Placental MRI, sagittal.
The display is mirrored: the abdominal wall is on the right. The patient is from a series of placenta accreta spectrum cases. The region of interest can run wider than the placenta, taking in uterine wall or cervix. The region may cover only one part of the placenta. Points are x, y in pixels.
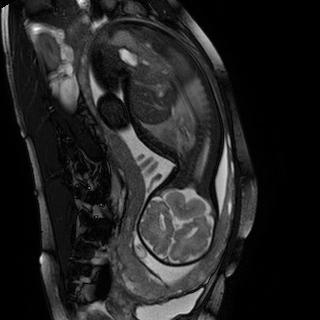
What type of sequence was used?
BTFE (balanced gradient echo).
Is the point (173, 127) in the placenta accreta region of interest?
No, it is outside.
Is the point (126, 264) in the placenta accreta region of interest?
Yes, it is inside.